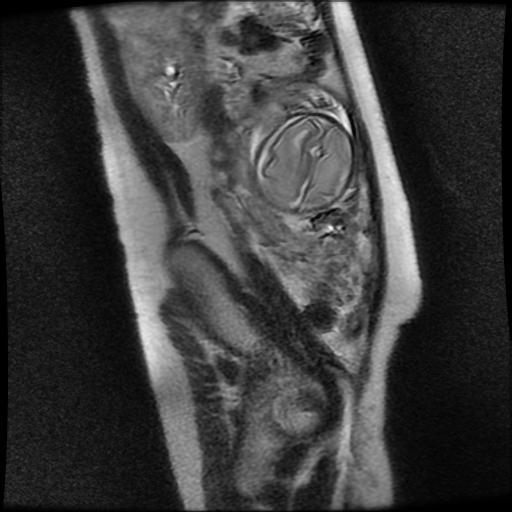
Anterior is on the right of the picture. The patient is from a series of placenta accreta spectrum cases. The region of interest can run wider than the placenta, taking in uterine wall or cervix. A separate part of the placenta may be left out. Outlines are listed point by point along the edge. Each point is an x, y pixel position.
Sagittal MRI of a pregnant patient, single-shot turbo spin echo, slices from one side toward the other.
Image 1: placental region of interest, outline 364,181 354,213 337,234 308,233 259,203 243,201 293,275 317,292 345,299 361,283 373,246.
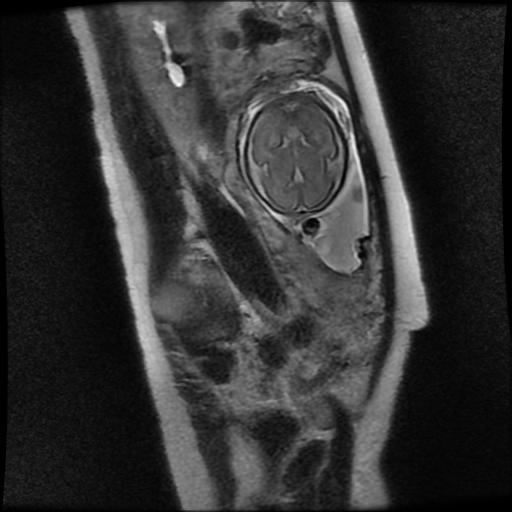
Image 2: region of interest, outline 250,201 273,263 316,325 299,385 336,380 363,365 378,350 382,316 372,212 357,266 345,272 325,269 298,237.
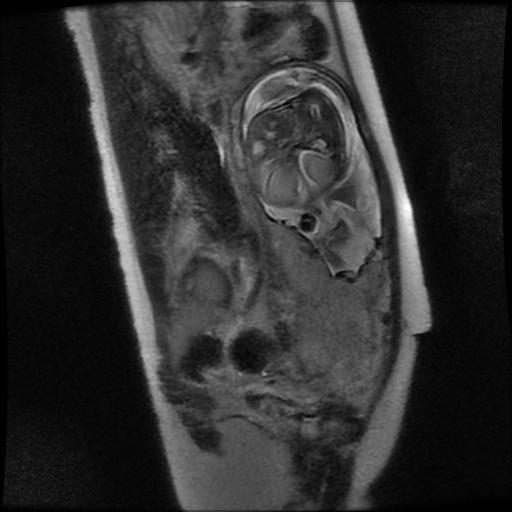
Image 3: region of interest, outline 260,213 270,308 283,349 277,371 331,409 363,403 389,328 384,234 362,270 345,282 331,279 293,230.
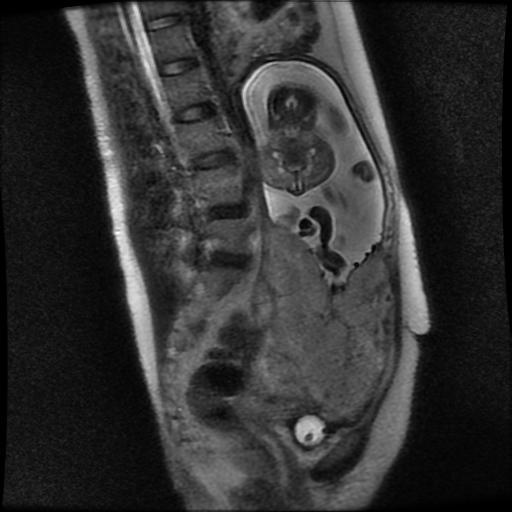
Image 4: region of interest, outline 262,216 261,275 253,294 259,358 243,400 246,418 259,427 301,415 355,421 385,372 389,346 394,283 380,238 345,286 331,294 304,245.
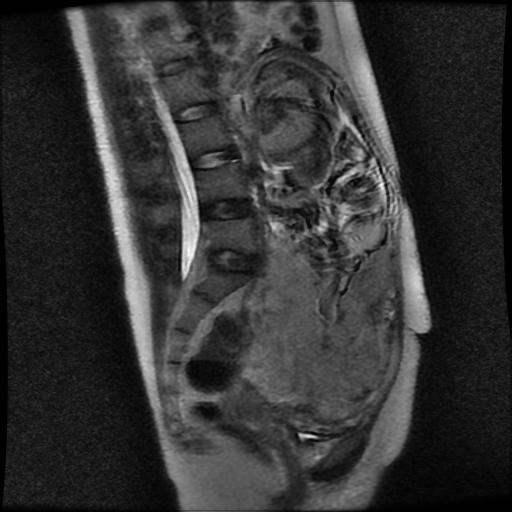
Image 5: region of interest, outline 264,224 247,298 247,365 227,399 231,417 251,426 295,414 341,422 360,412 385,369 394,314 393,239 352,279 327,326 315,312 311,270.
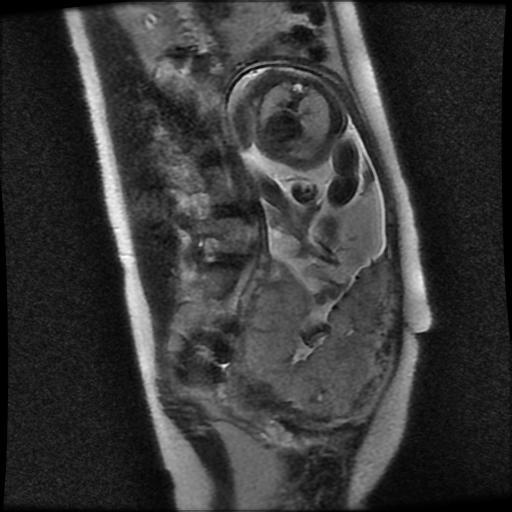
Image 6: region of interest, outline 265,252 243,302 239,347 225,371 228,399 244,413 315,421 355,409 377,390 389,361 399,287 394,255 356,277 324,342 303,362 286,364 303,292.
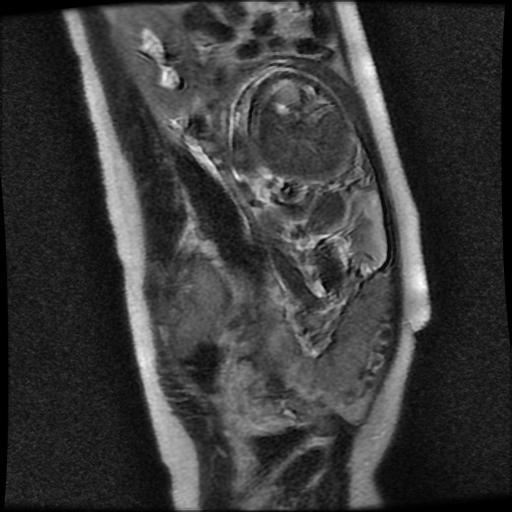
Image 7: region of interest, outline 259,248 242,319 242,350 290,401 310,407 355,404 369,392 386,361 395,319 391,265 356,295 327,349 305,354 294,343 267,258.
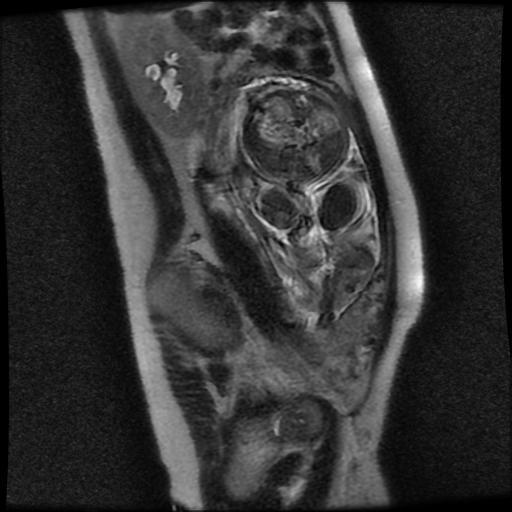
Image 8: region of interest, outline 380,269 319,340 315,364 331,379 349,378 368,361 385,298.